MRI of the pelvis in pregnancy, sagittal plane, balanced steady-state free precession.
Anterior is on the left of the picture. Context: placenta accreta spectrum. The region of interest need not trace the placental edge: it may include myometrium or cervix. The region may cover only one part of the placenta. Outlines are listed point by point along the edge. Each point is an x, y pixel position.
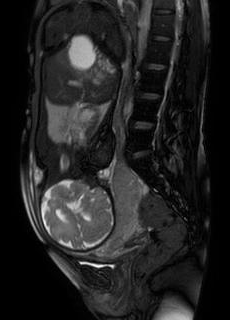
Region of interest for placenta accreta: outline 123,120 125,144 122,163 137,175 137,220 146,232 141,236 145,238 145,243 139,249 114,261 96,260 89,255 105,244 117,222 112,178 117,155 117,127.
Measurements: At its thickest the region measures about 20% of its long extent.